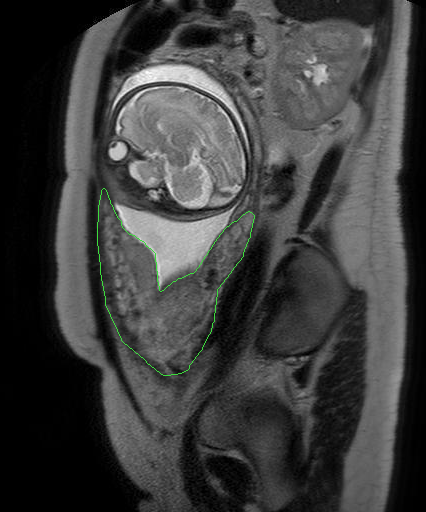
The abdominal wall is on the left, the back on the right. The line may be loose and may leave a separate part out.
MRI of the pelvis in pregnancy, sagittal plane, single-shot turbo spin echo, with an outline drawn in.
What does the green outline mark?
The placenta accreta region of interest. It takes up about 6% of the picture's area.